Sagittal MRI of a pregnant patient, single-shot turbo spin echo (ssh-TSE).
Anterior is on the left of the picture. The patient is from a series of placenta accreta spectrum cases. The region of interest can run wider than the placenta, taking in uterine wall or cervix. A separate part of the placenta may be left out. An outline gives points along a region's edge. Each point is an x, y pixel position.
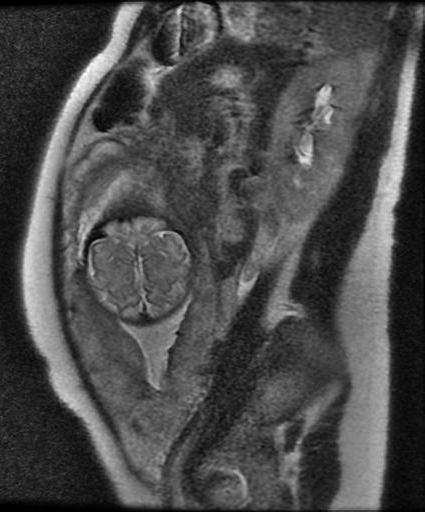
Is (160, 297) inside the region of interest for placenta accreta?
No.
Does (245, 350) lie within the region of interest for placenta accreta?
No.
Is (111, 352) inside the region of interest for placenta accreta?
Yes, it lies within the region.
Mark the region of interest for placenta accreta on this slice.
Region of interest for placenta accreta: outline 77,273 93,303 136,345 144,382 155,392 165,385 175,335 206,274 215,355 210,380 172,445 120,425 95,390 67,320.